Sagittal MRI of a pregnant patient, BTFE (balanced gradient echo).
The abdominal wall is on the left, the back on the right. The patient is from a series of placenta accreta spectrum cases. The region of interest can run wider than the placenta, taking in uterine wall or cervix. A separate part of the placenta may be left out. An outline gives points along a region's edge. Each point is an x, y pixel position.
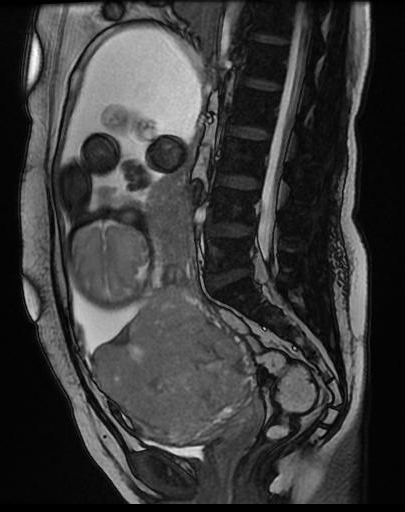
The region of interest for placenta accreta fills about 11% of the picture. It is at most about 50% as thick as it is long.
Position of the region of interest for placenta accreta: outline 184,165 198,281 220,320 250,349 262,405 253,420 226,436 177,447 131,432 125,410 90,374 94,351 163,288 147,194.